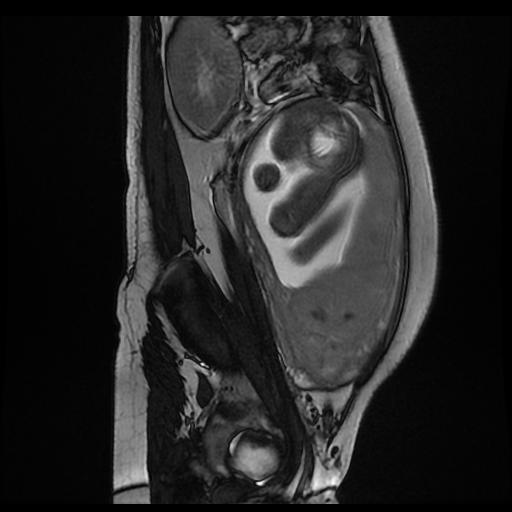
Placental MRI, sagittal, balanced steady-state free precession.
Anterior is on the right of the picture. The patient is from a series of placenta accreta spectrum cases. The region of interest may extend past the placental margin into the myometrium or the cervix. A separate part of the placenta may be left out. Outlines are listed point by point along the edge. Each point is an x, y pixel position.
The placenta accreta region of interest takes up about 7% of the picture's area. From top to bottom the region covers roughly 55% of the picture.
Position of the placenta accreta region of interest: outline 353,104 367,136 367,191 341,262 307,287 281,287 252,245 278,346 303,388 333,389 358,372 378,343 398,285 402,223 395,149 383,122.